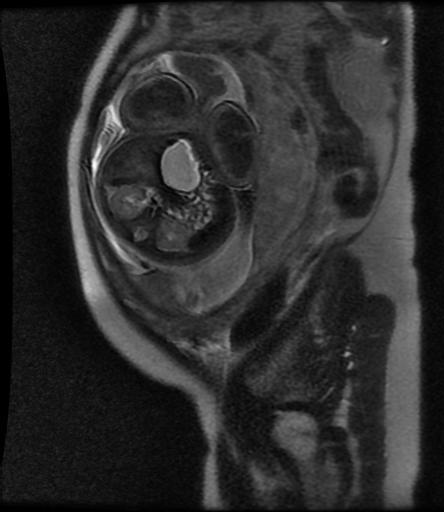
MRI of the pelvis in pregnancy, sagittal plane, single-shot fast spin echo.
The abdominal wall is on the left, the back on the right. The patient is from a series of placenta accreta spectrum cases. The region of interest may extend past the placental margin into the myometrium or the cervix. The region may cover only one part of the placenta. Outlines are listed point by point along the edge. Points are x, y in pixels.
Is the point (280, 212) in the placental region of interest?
Yes, it is inside.
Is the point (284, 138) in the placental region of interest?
Yes, it lies within the region.
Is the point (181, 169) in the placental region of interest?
No.
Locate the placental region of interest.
Placental region of interest: outline (252, 52) (282, 73) (303, 107) (316, 146) (308, 210) (284, 253) (256, 277) (262, 127) (233, 60).